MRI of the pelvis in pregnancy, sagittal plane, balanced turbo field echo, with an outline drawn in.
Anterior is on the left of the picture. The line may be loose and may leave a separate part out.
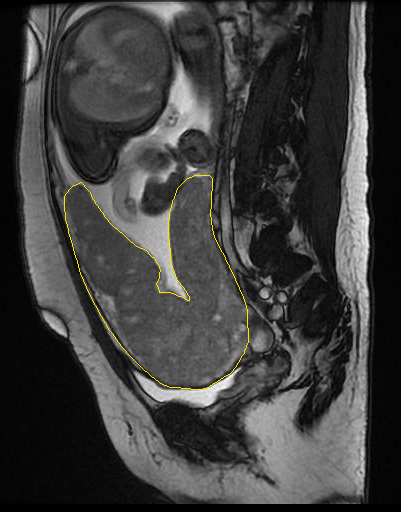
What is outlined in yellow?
The placental region of interest. It spans about 40% of the picture's height. It takes up about 10% of the picture's area.